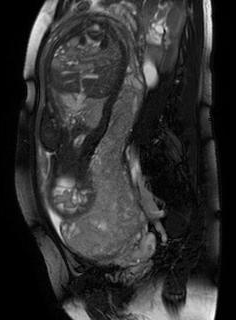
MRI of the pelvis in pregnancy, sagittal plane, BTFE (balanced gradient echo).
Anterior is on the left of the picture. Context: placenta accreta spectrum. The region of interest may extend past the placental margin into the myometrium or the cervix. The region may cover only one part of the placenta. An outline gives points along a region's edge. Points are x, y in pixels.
The placenta accreta region of interest spans about 65% of the picture's height.
Placenta accreta region of interest: outline (134, 56) (143, 92) (129, 134) (126, 159) (135, 201) (148, 220) (154, 246) (148, 259) (141, 262) (105, 265) (76, 254) (66, 241) (62, 224) (81, 218) (97, 204) (99, 187) (92, 166).